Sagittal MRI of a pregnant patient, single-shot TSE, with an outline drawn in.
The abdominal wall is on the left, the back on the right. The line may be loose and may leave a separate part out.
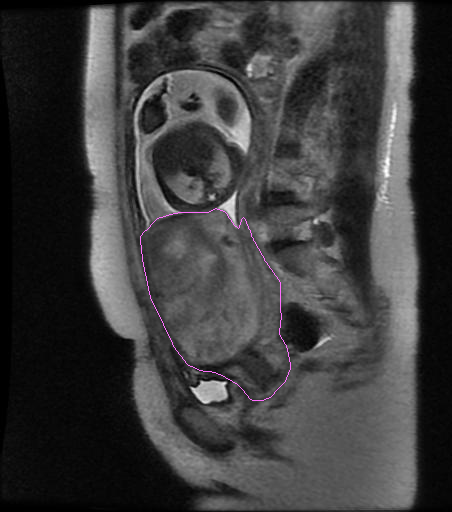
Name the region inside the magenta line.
The region of interest for placenta accreta. At its thickest the region measures about 55% of its long extent.